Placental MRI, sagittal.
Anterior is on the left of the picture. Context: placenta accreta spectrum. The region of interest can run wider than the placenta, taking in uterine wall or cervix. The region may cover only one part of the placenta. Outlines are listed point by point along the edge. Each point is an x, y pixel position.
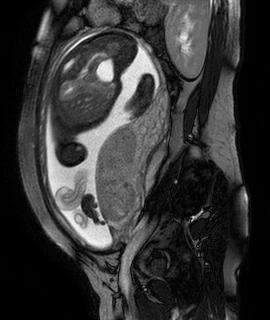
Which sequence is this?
Balanced steady-state free precession.
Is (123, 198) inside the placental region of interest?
Yes.
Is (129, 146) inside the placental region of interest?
Yes.
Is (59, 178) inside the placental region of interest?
No.
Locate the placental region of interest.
Placental region of interest: outline (129, 124) (168, 132) (145, 164) (140, 214) (130, 230) (119, 234) (110, 226) (101, 204) (96, 160) (115, 131).